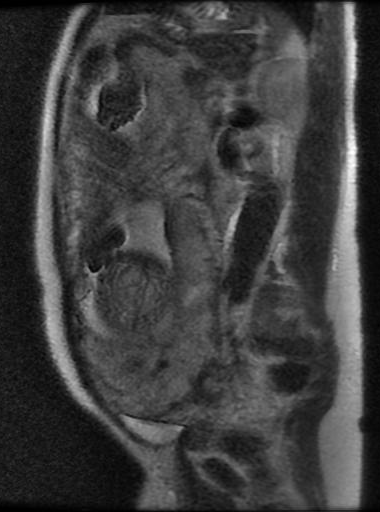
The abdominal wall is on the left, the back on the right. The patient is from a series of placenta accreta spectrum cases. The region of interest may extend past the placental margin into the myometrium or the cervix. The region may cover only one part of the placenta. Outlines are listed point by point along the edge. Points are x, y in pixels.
MRI of the pelvis in pregnancy, sagittal plane, single-shot turbo spin echo.
{"placental region of interest": "outline (187, 194) (206, 205) (223, 240) (221, 336) (202, 397) (176, 412) (148, 416) (100, 397) (83, 350) (85, 335) (137, 338) (162, 331) (176, 318) (179, 289) (165, 224) (171, 202)"}
The region spans about 45% of the picture's height.